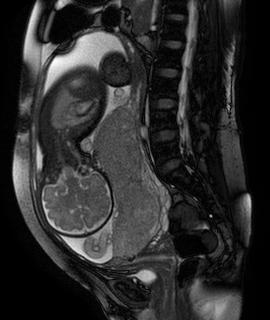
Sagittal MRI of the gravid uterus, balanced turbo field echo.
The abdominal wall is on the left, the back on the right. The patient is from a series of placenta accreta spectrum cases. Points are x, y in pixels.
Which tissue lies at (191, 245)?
Rectum or sigmoid colon.
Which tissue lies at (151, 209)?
Placenta.
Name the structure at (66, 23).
Maternal bowel.
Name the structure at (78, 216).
Fetal brain.
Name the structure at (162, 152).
Maternal vertebral body.